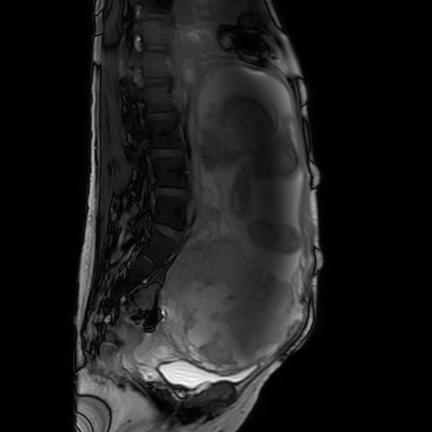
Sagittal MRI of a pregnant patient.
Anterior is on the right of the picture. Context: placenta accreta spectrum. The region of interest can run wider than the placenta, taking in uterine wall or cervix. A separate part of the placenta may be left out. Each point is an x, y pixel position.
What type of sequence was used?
Balanced steady-state free precession.
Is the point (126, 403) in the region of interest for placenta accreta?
No, it is outside.
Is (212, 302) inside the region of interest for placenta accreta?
Yes, it lies within the region.
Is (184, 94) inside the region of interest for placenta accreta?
No.